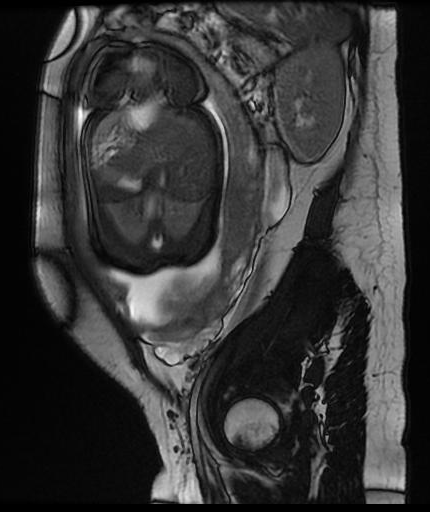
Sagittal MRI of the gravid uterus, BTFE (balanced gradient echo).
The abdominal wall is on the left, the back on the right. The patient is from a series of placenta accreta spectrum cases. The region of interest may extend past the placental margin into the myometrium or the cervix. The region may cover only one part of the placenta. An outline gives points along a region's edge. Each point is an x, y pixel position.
Position of the placenta accreta region of interest: outline (207, 68) (227, 84) (260, 135) (282, 149) (288, 175) (287, 209) (263, 233) (247, 278) (214, 339) (179, 363) (163, 360) (132, 326) (150, 327) (173, 318) (199, 303) (220, 277) (229, 163) (226, 134) (210, 91).
- The region spans about 60% of the picture's height.
- It fills about 6% of the picture.